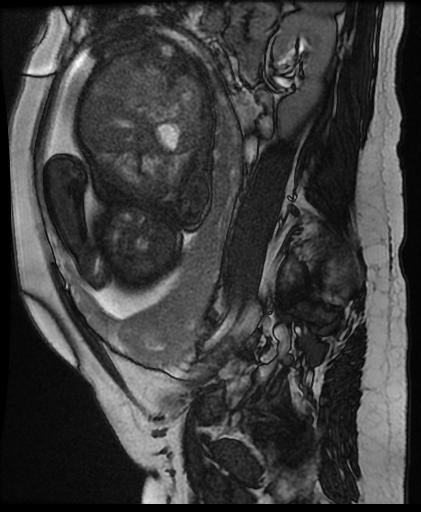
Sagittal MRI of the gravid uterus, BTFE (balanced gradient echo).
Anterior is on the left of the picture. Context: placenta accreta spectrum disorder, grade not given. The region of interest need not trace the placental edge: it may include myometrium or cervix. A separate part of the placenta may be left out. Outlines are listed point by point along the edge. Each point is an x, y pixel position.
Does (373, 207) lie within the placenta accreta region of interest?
No, it lies outside the region.
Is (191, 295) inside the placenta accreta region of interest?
Yes, it is inside.
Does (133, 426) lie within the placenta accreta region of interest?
No.
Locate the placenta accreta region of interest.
Placenta accreta region of interest: outline 223,94 236,121 242,152 241,181 209,311 208,328 193,353 164,371 152,370 108,348 86,322 63,256 76,283 92,304 112,317 138,313 163,295 172,284 217,194 218,125.